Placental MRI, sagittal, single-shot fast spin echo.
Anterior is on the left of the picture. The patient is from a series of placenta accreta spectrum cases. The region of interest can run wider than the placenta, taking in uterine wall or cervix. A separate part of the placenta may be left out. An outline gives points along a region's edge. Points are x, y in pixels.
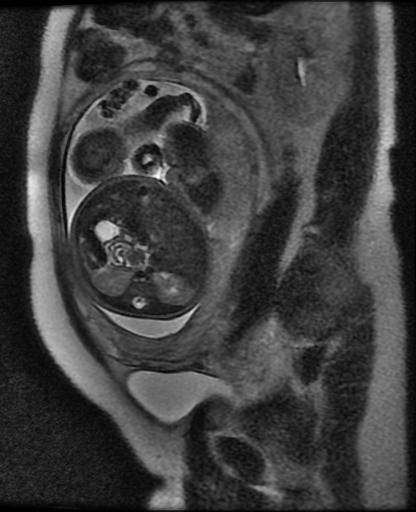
The placental region of interest is at most about 15% as thick as it is long.
{"placental region of interest": "outline 158,59 194,70 227,91 255,126 271,168 265,209 251,215 200,358 176,370 124,362 109,354 104,339 107,324 143,337 178,335 197,315 208,293 213,233 226,197 223,177 213,162 209,108 204,97 185,84 125,76 130,62"}